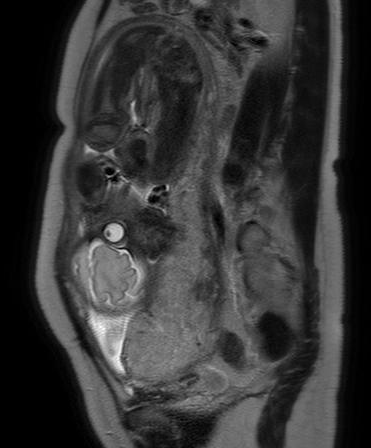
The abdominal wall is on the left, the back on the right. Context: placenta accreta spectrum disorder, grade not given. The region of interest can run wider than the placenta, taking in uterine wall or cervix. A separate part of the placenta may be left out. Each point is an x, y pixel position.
Sagittal MRI of the gravid uterus.
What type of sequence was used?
Single-shot fast spin echo.
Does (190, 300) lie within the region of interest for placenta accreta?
Yes, it is inside.
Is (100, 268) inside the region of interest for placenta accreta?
No.
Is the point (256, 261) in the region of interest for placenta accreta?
No.